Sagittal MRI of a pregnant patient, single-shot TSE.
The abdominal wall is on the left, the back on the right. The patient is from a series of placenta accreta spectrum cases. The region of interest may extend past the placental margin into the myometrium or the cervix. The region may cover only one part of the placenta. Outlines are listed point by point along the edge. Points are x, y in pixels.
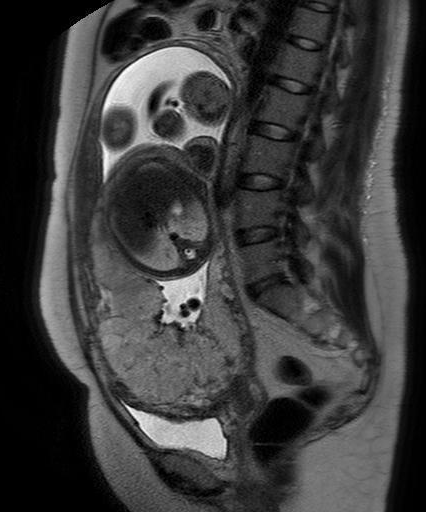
The placenta accreta region of interest fills about 10% of the picture.
Position of the placenta accreta region of interest: outline (98, 192) (98, 216) (115, 252) (164, 297) (155, 317) (158, 330) (204, 323) (212, 260) (224, 241) (255, 341) (251, 372) (259, 391) (252, 415) (236, 426) (222, 428) (214, 415) (172, 421) (128, 404) (108, 385) (76, 269) (76, 241).